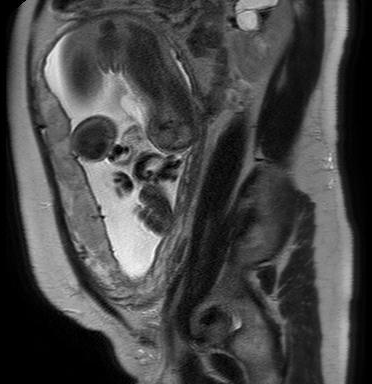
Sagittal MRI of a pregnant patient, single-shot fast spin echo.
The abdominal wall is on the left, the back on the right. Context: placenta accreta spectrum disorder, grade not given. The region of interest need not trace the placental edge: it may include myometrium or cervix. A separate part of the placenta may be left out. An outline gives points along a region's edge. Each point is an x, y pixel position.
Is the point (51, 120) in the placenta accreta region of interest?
Yes.
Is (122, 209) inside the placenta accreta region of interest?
No.
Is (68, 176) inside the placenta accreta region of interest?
Yes, it lies within the region.
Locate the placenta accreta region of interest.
Placenta accreta region of interest: outline 38,61 48,90 67,120 66,142 70,154 86,179 121,275 117,287 100,287 82,265 64,220 51,162 36,121 34,74.